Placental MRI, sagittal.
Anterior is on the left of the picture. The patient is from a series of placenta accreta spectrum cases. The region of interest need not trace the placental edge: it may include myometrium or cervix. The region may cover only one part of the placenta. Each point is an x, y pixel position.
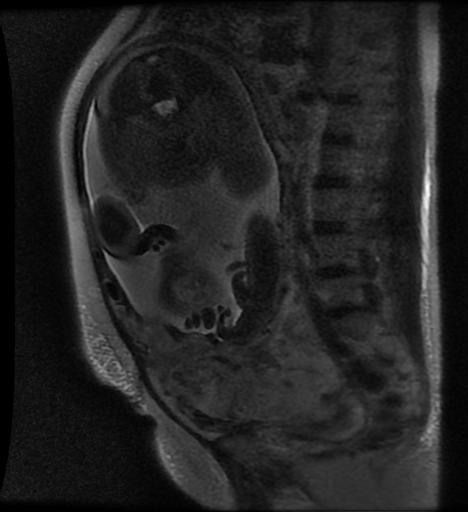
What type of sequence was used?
Single-shot turbo spin echo.
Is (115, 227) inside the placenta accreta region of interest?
No, it lies outside the region.
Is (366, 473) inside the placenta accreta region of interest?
No.
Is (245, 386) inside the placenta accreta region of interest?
Yes.